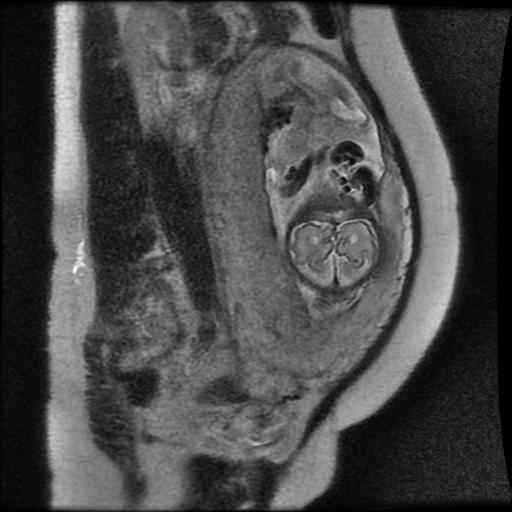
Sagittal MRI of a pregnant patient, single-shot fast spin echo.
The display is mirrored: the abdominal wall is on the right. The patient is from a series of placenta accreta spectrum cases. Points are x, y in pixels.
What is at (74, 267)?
Subcutaneous fat.
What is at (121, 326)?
Rectum or sigmoid colon.
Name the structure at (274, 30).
Maternal bowel.
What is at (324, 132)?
Fetal trunk.
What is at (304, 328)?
Placenta.